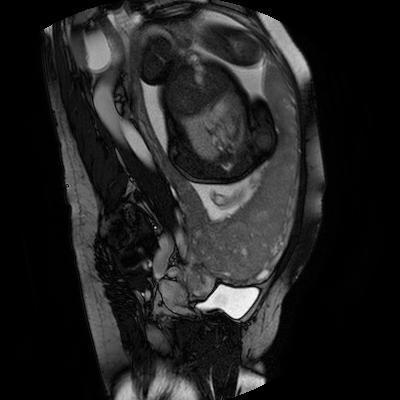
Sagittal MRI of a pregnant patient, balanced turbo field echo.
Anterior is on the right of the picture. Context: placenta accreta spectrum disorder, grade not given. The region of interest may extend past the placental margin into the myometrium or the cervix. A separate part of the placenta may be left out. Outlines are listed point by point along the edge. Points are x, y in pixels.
The placental region of interest fills about 7% of the picture. It spans about 60% of the picture's height.
{"placental region of interest": "outline 269,53 264,92 280,125 279,146 272,166 241,209 220,223 207,221 191,185 162,155 181,199 195,259 213,279 242,286 267,279 278,264 293,230 299,196 302,149 297,104 291,81"}